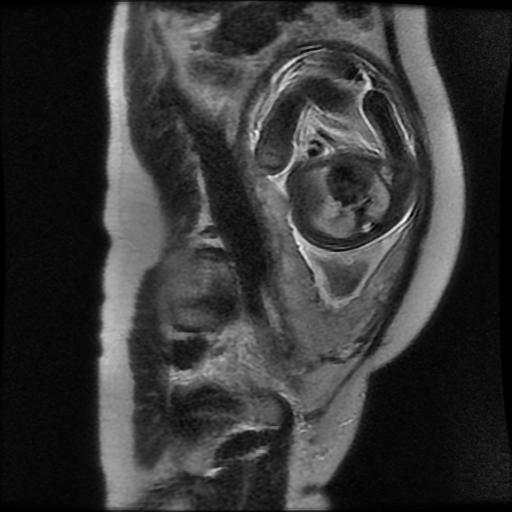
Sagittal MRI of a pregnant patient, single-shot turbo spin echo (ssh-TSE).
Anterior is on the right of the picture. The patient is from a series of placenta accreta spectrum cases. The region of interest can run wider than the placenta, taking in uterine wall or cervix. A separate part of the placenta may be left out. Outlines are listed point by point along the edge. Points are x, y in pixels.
- The placenta accreta region of interest takes up about 4% of the picture's area.
- From top to bottom the region covers roughly 45% of the picture.
Position of the placenta accreta region of interest: outline 241,139 239,156 243,174 273,266 273,299 279,329 300,360 340,361 357,348 387,304 405,256 412,220 391,254 349,305 343,308 324,306 317,300 302,261 294,252 285,198 250,161.